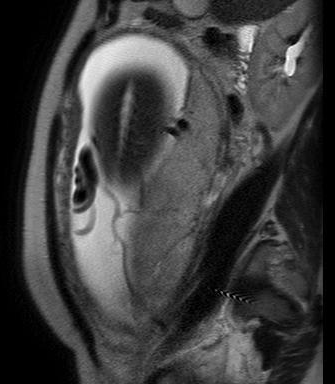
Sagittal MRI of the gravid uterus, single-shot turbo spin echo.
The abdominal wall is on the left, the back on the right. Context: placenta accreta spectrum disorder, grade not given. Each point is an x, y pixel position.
Amniotic fluid: (118, 53), (176, 71) and (108, 287).
Fetal limb: (144, 126).
Iliopsoas muscle: (213, 278).
Placenta: (146, 294).